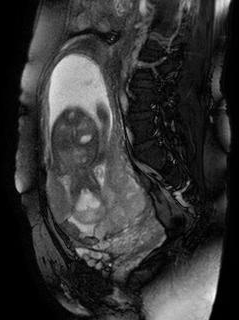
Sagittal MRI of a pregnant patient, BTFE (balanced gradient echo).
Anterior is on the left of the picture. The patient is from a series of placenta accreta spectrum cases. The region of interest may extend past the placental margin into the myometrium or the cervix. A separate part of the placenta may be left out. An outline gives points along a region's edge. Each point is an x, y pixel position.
Measurements: The region of interest for placenta accreta takes up about 9% of the picture's area.
Region of interest for placenta accreta: outline (118, 114) (129, 161) (155, 207) (160, 228) (159, 234) (143, 252) (113, 256) (107, 251) (73, 246) (61, 231) (46, 203) (47, 171) (44, 159) (62, 184) (65, 198) (71, 207) (70, 215) (65, 218) (78, 229) (79, 237) (90, 236) (94, 233) (94, 226) (109, 209) (102, 190) (109, 139) (114, 117).